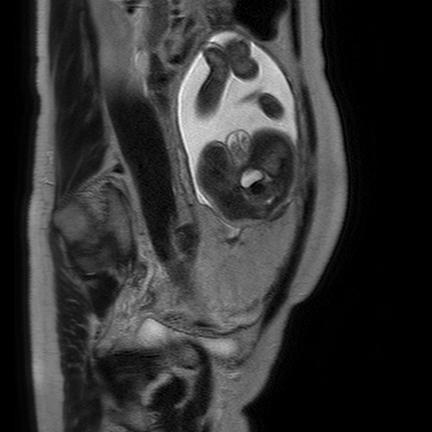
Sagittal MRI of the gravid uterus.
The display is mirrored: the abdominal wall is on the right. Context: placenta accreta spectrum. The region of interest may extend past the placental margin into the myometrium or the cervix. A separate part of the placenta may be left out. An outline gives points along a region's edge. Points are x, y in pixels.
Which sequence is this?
Single-shot TSE.
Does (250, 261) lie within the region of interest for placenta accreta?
Yes, it lies within the region.
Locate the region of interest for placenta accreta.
Region of interest for placenta accreta: outline 290,202 272,225 247,227 232,243 212,211 190,203 197,248 189,278 198,308 225,314 249,304 274,283 295,239 295,205.